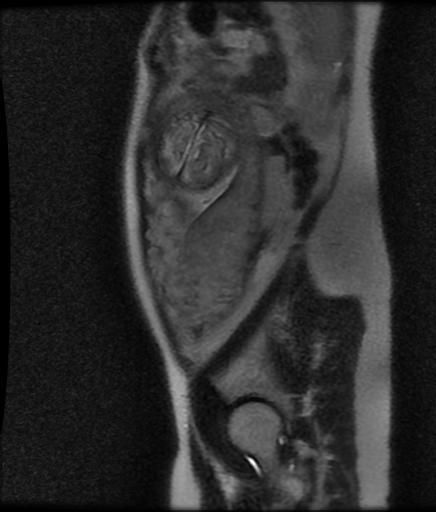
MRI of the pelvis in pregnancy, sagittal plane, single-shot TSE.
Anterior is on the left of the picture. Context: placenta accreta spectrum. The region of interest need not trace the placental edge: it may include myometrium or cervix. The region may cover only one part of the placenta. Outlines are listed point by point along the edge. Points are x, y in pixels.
- From top to bottom the placenta accreta region of interest covers roughly 35% of the picture.
Position of the placenta accreta region of interest: outline 250,155 259,162 259,213 239,300 222,322 195,331 162,309 166,284 191,227 232,186.